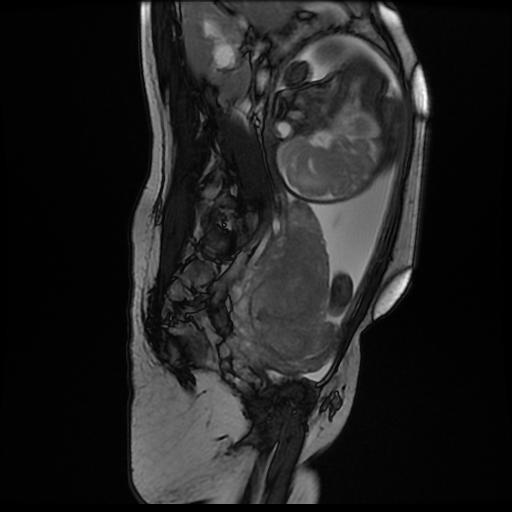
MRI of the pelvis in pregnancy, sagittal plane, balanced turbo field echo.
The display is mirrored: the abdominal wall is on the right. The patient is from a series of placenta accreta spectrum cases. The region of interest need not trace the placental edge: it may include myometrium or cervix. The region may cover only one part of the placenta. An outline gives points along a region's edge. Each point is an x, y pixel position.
{"region of interest for placenta accreta": "outline 276,189 279,236 230,290 234,320 227,344 235,358 309,373 340,335 324,317 326,248 307,206 288,204"}
At its thickest the region measures about 50% of its long extent. It fills about 5% of the picture.